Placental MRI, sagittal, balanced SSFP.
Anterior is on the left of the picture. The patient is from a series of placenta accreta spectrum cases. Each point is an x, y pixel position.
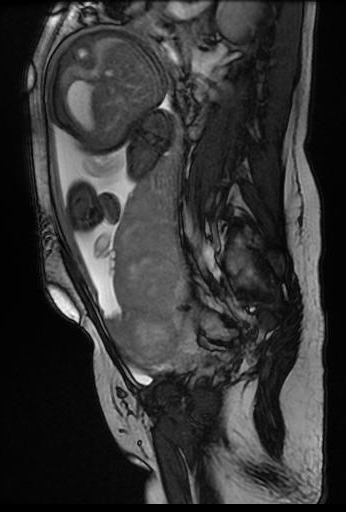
Position of the paraspinal muscle: (263, 66).
Position of the amniotic fluid: (71, 167) and (118, 183).
Position of the placenta: (184, 308) and (122, 334).
Position of the subcutaneous fat: (301, 406).
Position of the hip or thigh muscle: (172, 465).